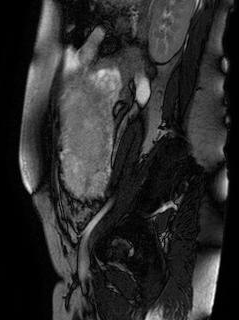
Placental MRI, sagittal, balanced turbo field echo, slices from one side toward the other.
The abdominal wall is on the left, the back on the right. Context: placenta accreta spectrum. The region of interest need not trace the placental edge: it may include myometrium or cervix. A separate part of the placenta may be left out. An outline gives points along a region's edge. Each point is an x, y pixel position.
Image 1: placental region of interest, outline 84,81 95,84 111,106 110,175 100,198 70,193 59,170 60,103 72,84.
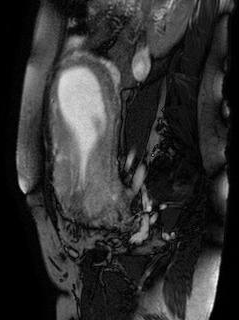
Image 2: region of interest, outline 57,107 76,139 78,188 84,186 92,151 108,132 110,125 114,131 117,169 127,197 128,217 113,228 68,222 60,212 58,194 53,184 50,121 50,116.
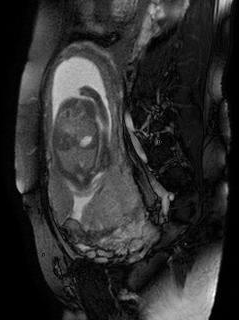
Image 3: region of interest, outline 120,128 133,179 157,235 140,250 117,254 66,240 52,216 47,187 50,169 70,190 73,204 67,217 80,225 82,210 114,170 113,142.
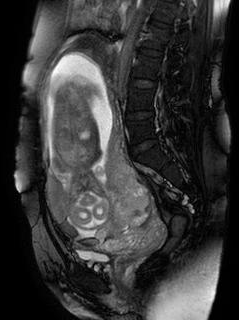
Image 4: region of interest, outline 120,126 130,160 155,194 165,236 160,246 137,254 115,255 74,248 56,231 48,210 45,198 46,172 51,170 69,196 66,220 77,231 77,238 93,238 111,219 112,204 106,161 113,132.
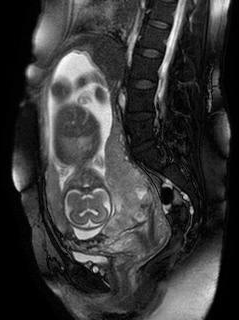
Image 5: region of interest, outline 117,106 130,155 151,179 169,229 160,245 143,254 87,254 59,241 44,207 44,172 49,164 57,177 62,215 72,232 79,239 97,235 115,212 106,174 105,143 112,134.
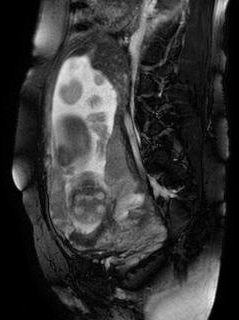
Image 6: region of interest, outline 122,116 140,182 161,213 166,228 164,241 155,250 134,254 114,250 74,253 58,236 48,214 48,167 57,166 62,172 63,204 74,229 84,235 94,231 114,207 114,187 105,176 106,155 113,128.
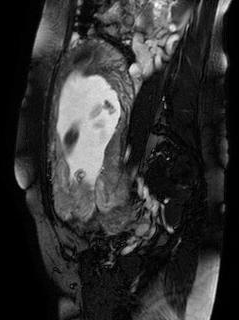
Image 7: region of interest, outline 124,109 121,161 130,182 133,218 117,233 101,231 98,224 94,229 81,233 70,228 58,216 52,200 48,133 53,130 57,135 67,164 67,176 79,184 83,181 94,186 104,163 105,150.
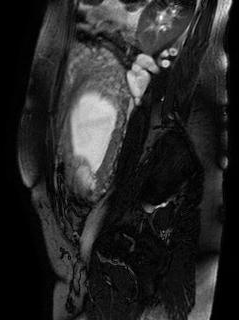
Image 8: region of interest, outline 58,146 72,156 82,157 88,162 90,171 94,175 103,173 105,190 97,200 92,201 85,197 83,201 70,182 68,189.